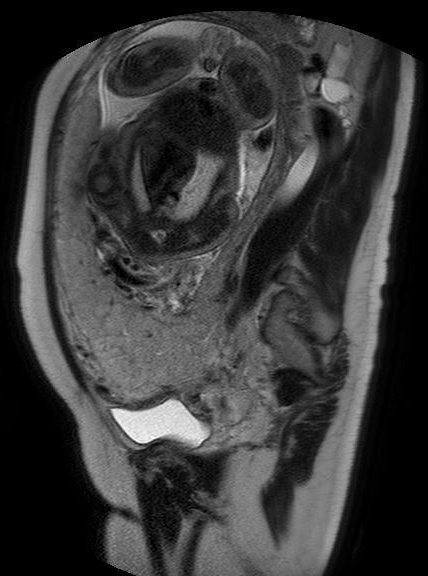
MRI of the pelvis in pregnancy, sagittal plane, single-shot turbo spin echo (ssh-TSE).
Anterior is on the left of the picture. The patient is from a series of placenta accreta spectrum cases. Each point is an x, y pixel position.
Umbilical cord: (214, 47).
Fetal trunk: (170, 160).
Placenta: (75, 251).
Maternal bladder: (140, 430).
Pubic bone: (161, 503).
Hip or thigh muscle: (218, 541).